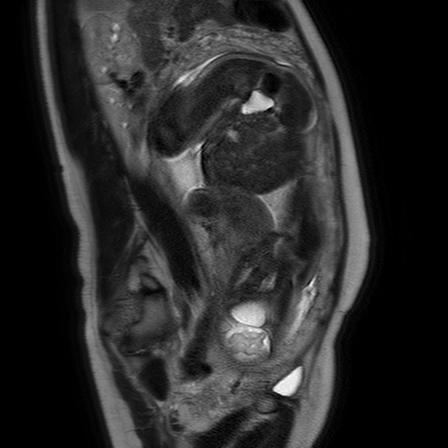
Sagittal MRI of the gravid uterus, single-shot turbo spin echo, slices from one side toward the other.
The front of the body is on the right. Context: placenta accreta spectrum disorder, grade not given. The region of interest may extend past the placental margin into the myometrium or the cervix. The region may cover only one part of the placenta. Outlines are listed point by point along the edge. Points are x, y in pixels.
Image 1: placenta accreta region of interest, outline (330, 135) (323, 135) (320, 144) (319, 169) (325, 194) (328, 236) (325, 258) (315, 293) (297, 335) (278, 364) (260, 370) (237, 369) (244, 374) (262, 374) (289, 362) (314, 334) (336, 290) (340, 243) (335, 198) (335, 162).
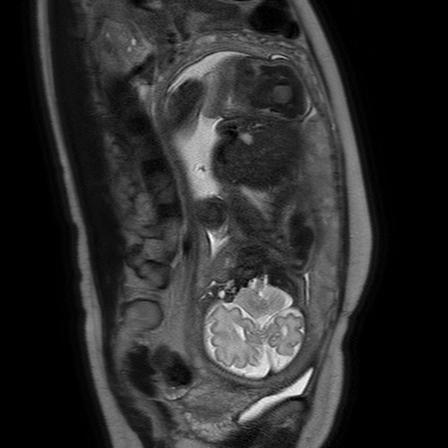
Image 2: region of interest, outline (316, 113) (306, 127) (305, 135) (311, 179) (323, 212) (323, 229) (305, 348) (291, 371) (273, 384) (237, 385) (208, 372) (203, 366) (198, 382) (186, 400) (186, 405) (201, 417) (221, 418) (263, 390) (288, 385) (313, 360) (329, 327) (338, 292) (341, 207) (336, 160) (327, 120).
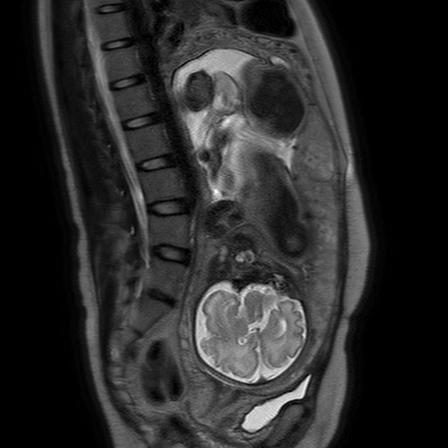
Image 3: region of interest, outline (316, 106) (306, 120) (296, 159) (298, 179) (318, 237) (311, 260) (315, 337) (295, 369) (262, 386) (224, 387) (202, 370) (190, 371) (185, 412) (199, 425) (219, 423) (235, 404) (287, 388) (311, 366) (325, 340) (338, 297) (342, 201) (334, 137).
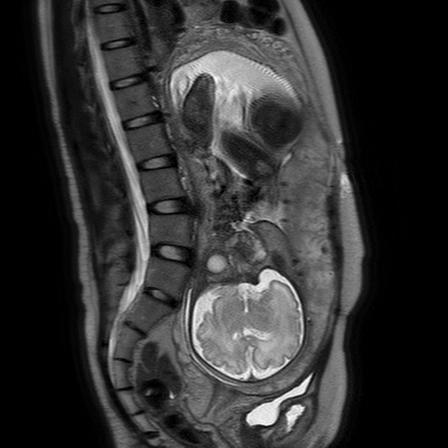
Image 4: region of interest, outline (309, 103) (283, 188) (302, 254) (313, 338) (294, 369) (279, 379) (249, 387) (225, 385) (192, 368) (185, 390) (193, 418) (205, 424) (226, 421) (243, 408) (292, 385) (321, 343) (333, 299) (333, 177) (326, 136).
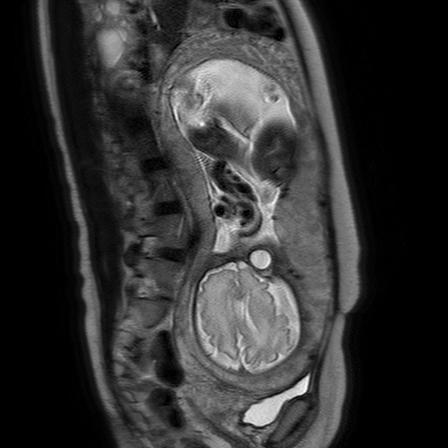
Image 5: region of interest, outline (165, 84) (164, 139) (198, 219) (199, 249) (178, 305) (178, 336) (188, 368) (188, 385) (203, 409) (233, 414) (300, 378) (317, 351) (327, 303) (322, 151) (309, 112) (292, 96) (298, 148) (292, 173) (279, 196) (275, 223) (303, 294) (304, 327) (286, 367) (261, 378) (237, 378) (215, 366) (198, 350) (187, 322) (185, 307) (210, 244) (213, 210) (201, 167) (173, 117).
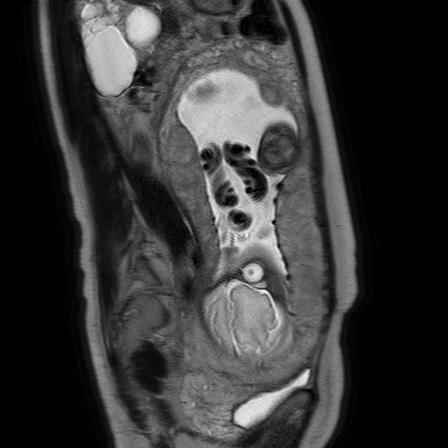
Image 6: region of interest, outline (296, 103) (298, 155) (279, 195) (276, 214) (277, 238) (292, 289) (293, 344) (280, 358) (256, 367) (236, 365) (204, 332) (200, 295) (213, 267) (217, 229) (191, 136) (169, 113) (161, 124) (159, 136) (165, 164) (204, 257) (203, 276) (188, 303) (190, 369) (183, 389) (186, 400) (200, 409) (234, 404) (297, 373) (321, 332) (329, 289) (326, 244) (308, 127).